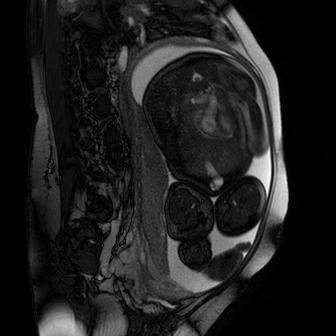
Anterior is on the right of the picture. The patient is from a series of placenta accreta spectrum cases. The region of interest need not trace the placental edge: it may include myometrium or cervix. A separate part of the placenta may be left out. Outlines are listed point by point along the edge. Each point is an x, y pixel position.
Sagittal MRI of a pregnant patient, balanced SSFP.
Position of the placenta accreta region of interest: outline 127,96 124,97 139,193 137,257 141,294 146,292 171,302 177,301 191,295 172,279 168,271 162,205 166,172 140,107.
Measurements: The region fills about 5% of the picture. It spans about 60% of the picture's height.